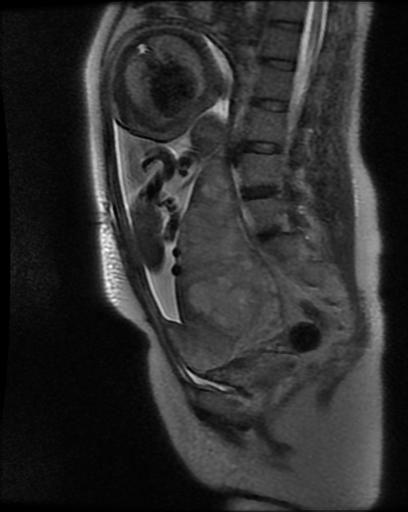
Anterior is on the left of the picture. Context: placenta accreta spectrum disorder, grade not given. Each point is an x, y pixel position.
Sagittal MRI of the gravid uterus, single-shot turbo spin echo.
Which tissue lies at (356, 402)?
Subcutaneous fat.
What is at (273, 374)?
Cervix.
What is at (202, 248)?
Placenta.
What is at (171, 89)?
Fetal brain.